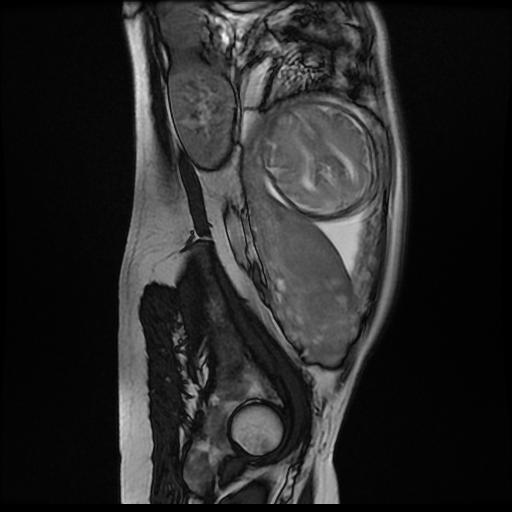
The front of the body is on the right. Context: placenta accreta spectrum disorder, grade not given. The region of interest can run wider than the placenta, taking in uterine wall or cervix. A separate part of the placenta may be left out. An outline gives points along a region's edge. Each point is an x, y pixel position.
Sagittal MRI of a pregnant patient, two sequences at about the same level.
Image 1, balanced turbo field echo: placental region of interest, outline 244,179 275,319 307,363 336,368 360,325 335,250 311,223.
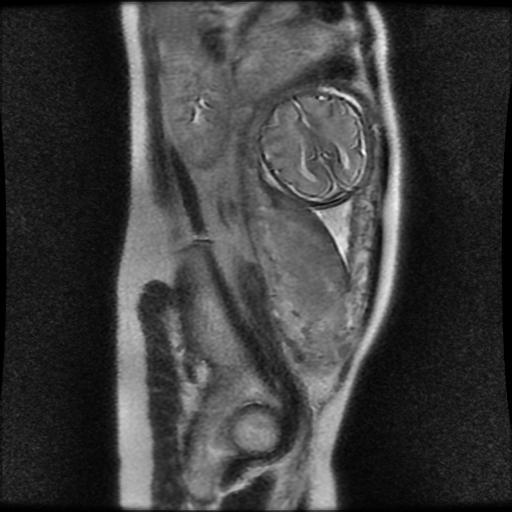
Image 2, single-shot fast spin echo: region of interest, outline 253,178 243,179 246,219 267,302 296,358 323,370 352,348 361,330 345,274 317,215.